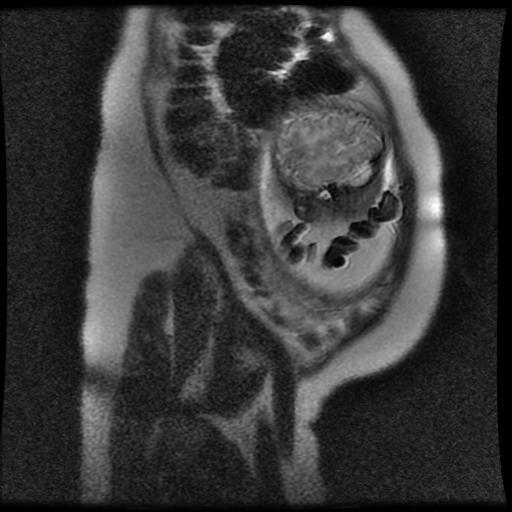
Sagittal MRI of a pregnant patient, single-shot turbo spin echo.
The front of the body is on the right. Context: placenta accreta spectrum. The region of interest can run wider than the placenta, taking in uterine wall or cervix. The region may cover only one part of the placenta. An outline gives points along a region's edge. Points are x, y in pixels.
Position of the placenta accreta region of interest: outline 256,163 254,179 239,199 232,238 254,287 276,317 315,349 350,326 388,288 389,260 373,284 356,291 316,288 271,249 259,214.
From top to bottom the region covers roughly 35% of the picture. It fills about 3% of the picture.